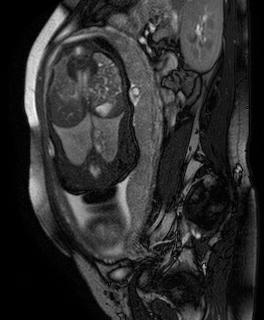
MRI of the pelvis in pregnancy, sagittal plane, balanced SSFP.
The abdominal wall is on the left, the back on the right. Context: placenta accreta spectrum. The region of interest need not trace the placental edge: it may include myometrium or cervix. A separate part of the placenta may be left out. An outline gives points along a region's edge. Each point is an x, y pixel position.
The placental region of interest is at most about 15% as thick as it is long. It fills about 6% of the picture.
Position of the placental region of interest: outline 109,27 138,40 158,89 163,116 162,148 152,200 139,235 127,252 126,241 133,225 127,190 143,152 134,119 141,90 109,34.